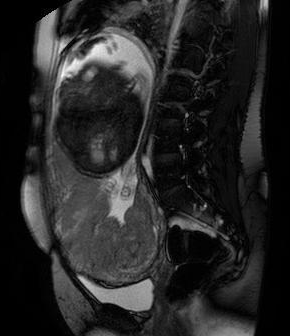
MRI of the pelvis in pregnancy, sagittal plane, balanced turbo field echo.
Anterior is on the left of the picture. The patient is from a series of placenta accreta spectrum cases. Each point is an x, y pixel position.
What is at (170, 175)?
Maternal vertebral body.
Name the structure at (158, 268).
Cervix.
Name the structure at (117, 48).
Amniotic fluid.
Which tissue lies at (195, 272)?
Rectum or sigmoid colon.